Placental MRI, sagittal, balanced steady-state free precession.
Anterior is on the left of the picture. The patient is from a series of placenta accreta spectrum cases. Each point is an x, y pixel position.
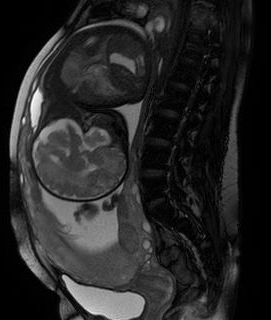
Fetal trunk: (101, 58) and (75, 75).
Maternal vertebral body: (176, 99).
Fetal brain: (49, 164).
Placenta: (89, 275).
Maternal bladder: (107, 301).